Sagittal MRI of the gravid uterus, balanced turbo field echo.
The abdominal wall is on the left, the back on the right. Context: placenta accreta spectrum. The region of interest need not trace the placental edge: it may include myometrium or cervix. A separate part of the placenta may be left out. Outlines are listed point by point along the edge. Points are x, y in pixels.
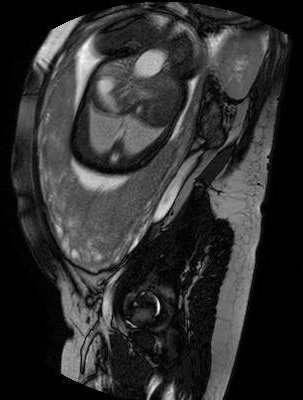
Position of the placenta accreta region of interest: outline (72, 57) (73, 88) (67, 147) (70, 168) (78, 184) (93, 193) (109, 193) (157, 159) (175, 140) (183, 137) (185, 144) (181, 162) (151, 212) (143, 235) (132, 250) (101, 271) (85, 270) (67, 257) (55, 241) (40, 194) (38, 113) (47, 83) (55, 70).
- The region fills about 10% of the picture.
- It spans about 55% of the picture's height.